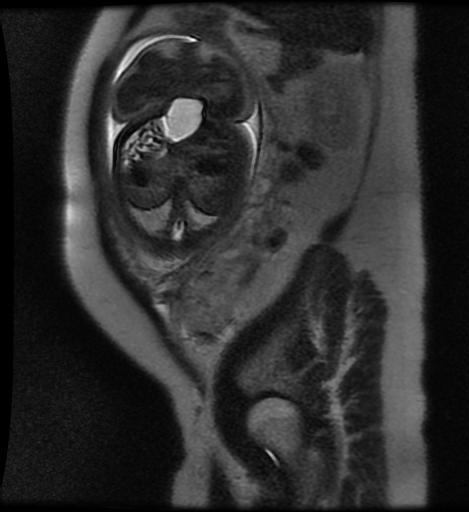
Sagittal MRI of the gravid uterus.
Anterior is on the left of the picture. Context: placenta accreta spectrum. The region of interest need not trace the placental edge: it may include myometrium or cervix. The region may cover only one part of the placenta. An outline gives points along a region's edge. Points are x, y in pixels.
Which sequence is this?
Single-shot turbo spin echo (ssh-TSE).
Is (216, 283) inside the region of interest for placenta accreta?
Yes, it lies within the region.
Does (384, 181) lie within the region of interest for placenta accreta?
No.
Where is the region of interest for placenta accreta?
Region of interest for placenta accreta: outline (259, 185) (252, 254) (228, 311) (201, 330) (184, 317) (191, 281).